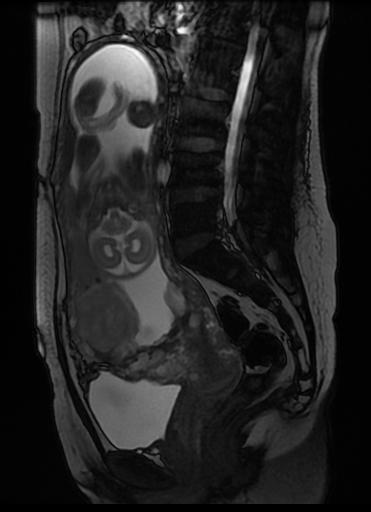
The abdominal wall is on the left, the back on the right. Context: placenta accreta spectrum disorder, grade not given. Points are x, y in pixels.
MRI of the pelvis in pregnancy, sagittal plane, balanced SSFP.
{"amniotic fluid": "(120, 65) and (149, 301)", "umbilical cord": "(104, 125)", "subcutaneous fat": "(311, 251)", "placenta": "(92, 307)", "cervix": "(214, 371)"}